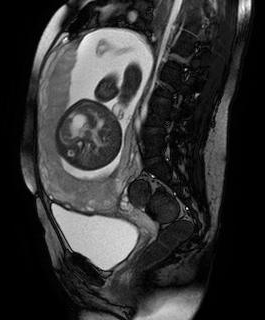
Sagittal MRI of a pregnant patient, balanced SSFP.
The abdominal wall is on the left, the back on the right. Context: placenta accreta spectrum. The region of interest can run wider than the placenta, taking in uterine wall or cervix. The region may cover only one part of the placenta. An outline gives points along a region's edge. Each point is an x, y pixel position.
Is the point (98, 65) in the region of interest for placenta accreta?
No.
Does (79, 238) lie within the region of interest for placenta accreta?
No, it is outside.
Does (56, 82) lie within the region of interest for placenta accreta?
Yes, it lies within the region.
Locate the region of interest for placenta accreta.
Region of interest for placenta accreta: outline 64,43 74,46 75,55 68,98 53,134 57,160 64,171 91,183 108,179 119,166 127,128 133,124 139,157 137,175 122,186 119,207 111,213 91,215 68,208 52,200 39,177 37,108 41,70 52,50.